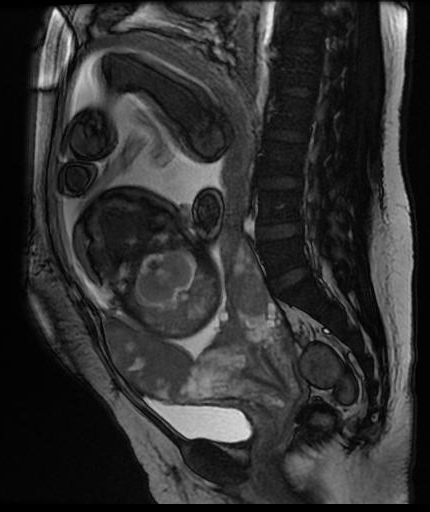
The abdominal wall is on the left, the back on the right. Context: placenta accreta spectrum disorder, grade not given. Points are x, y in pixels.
Placental MRI, sagittal, BTFE (balanced gradient echo).
{"amniotic fluid": "(183, 178)", "maternal vertebral body": "(279, 255)", "placenta": "(232, 333)", "maternal bladder": "(219, 428)", "subcutaneous fat": "(160, 452)"}